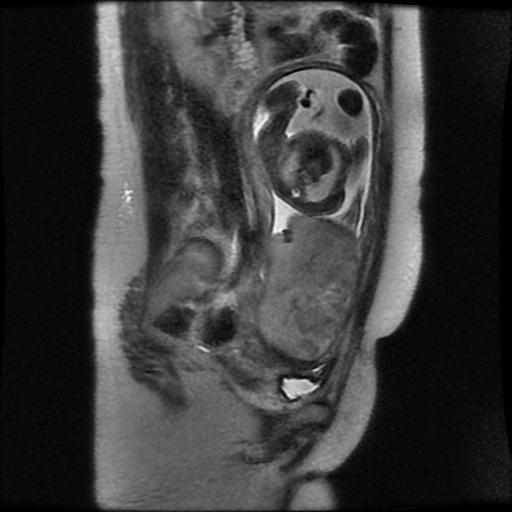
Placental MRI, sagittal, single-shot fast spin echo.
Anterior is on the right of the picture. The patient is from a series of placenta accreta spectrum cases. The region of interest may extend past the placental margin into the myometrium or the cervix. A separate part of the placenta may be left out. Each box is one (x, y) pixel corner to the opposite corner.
The placenta accreta region of interest spans about 30% of the picture's height. It takes up about 5% of the picture's area.
Placenta accreta region of interest: box (252, 215) to (360, 364).